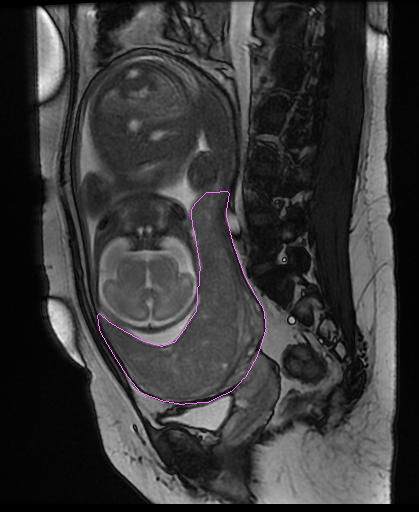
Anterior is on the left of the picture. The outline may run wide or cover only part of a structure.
Sagittal MRI of the gravid uterus, balanced turbo field echo, with an outline drawn in.
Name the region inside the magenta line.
The region of interest for placenta accreta. At its thickest the region measures about 35% of its long extent. It spans about 40% of the picture's height.